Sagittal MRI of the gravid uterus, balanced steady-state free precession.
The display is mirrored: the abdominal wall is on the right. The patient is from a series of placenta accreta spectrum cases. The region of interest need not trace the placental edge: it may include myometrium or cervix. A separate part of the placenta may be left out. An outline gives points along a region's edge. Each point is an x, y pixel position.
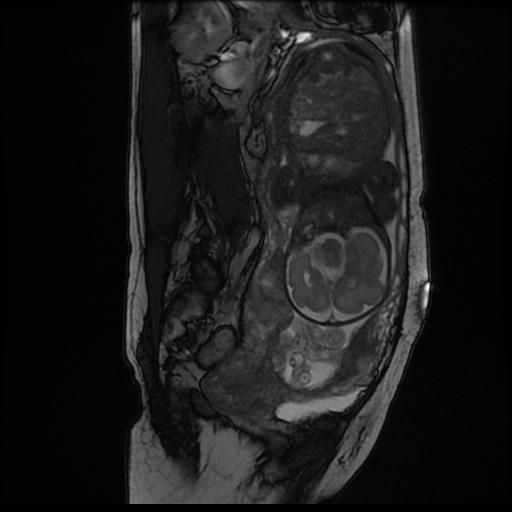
Placental region of interest: outline 269,203 266,243 244,301 240,328 231,351 210,372 206,388 220,406 234,411 346,394 375,373 394,347 397,332 405,280 404,218 392,287 344,354 335,374 305,391 284,381 283,357 277,351 279,330 292,319 283,287 283,249.
The region spans about 40% of the picture's height.